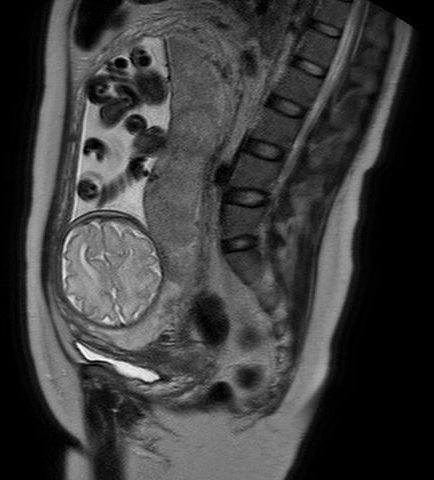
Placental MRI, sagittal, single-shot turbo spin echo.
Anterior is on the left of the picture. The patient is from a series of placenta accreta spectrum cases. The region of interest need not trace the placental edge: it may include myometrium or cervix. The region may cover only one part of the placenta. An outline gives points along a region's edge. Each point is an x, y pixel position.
Position of the placenta accreta region of interest: outline (172, 9) (219, 16) (233, 32) (239, 57) (234, 115) (208, 186) (204, 278) (188, 304) (147, 225) (143, 199) (171, 133) (166, 16).
The region fills about 8% of the picture. It is at most about 25% as thick as it is long.